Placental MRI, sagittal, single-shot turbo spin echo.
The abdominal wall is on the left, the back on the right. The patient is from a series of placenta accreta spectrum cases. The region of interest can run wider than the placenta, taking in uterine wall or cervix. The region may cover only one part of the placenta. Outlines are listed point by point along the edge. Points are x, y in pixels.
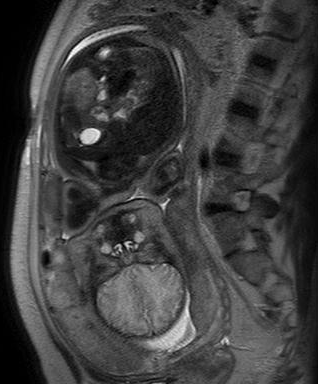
The region of interest for placenta accreta takes up about 9% of the picture's area. From top to bottom the region covers roughly 50% of the picture.
Position of the region of interest for placenta accreta: outline 187,183 194,185 197,227 228,295 228,327 213,345 163,376 118,379 95,370 62,337 55,320 48,299 54,252 64,241 82,296 112,333 127,336 151,352 182,351 194,340 196,324 190,279 170,222 169,202.